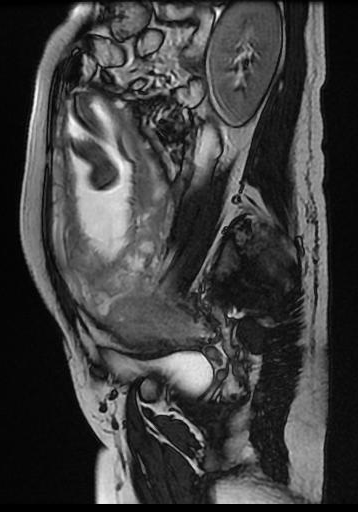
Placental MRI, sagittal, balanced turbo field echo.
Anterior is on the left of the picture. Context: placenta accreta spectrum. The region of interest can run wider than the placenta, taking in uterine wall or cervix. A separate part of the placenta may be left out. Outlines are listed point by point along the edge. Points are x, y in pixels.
From top to bottom the region of interest for placenta accreta covers roughly 45% of the picture. It fills about 9% of the picture.
{"region of interest for placenta accreta": "outline 113,107 127,111 163,165 171,196 162,285 168,297 214,334 206,346 121,341 87,313 64,277 54,242 52,211 53,159 63,133 78,182 80,218 103,260 119,251 131,220 131,150"}